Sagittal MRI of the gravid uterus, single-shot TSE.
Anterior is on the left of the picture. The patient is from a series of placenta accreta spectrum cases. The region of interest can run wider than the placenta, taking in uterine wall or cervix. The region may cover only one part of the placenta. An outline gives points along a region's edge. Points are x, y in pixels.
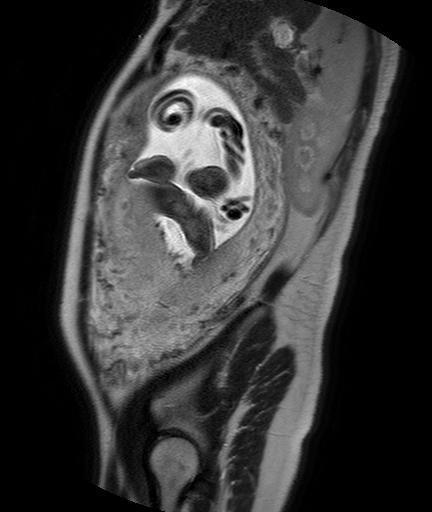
Position of the region of interest for placenta accreta: outline (112, 152) (181, 273) (234, 237) (220, 308) (182, 352) (129, 380) (116, 380) (104, 367) (92, 335) (96, 211).
- At its thickest the region measures about 45% of its long extent.